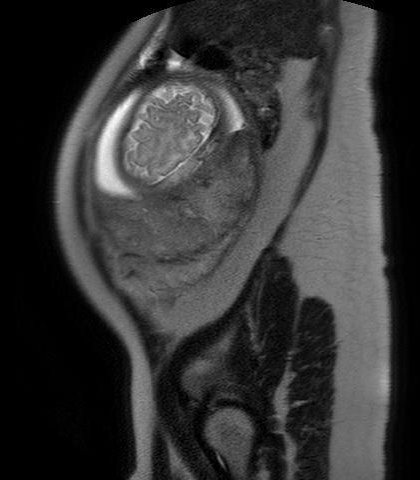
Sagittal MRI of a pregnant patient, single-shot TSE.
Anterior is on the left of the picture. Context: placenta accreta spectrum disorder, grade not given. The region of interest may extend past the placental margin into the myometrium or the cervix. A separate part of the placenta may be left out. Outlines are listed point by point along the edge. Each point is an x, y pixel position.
Measurements: The placenta accreta region of interest is at most about 50% as thick as it is long. It fills about 7% of the picture.
Position of the placenta accreta region of interest: outline 251,129 254,198 214,268 186,289 159,295 122,274 100,240 95,189 131,202 175,196 216,167 234,133.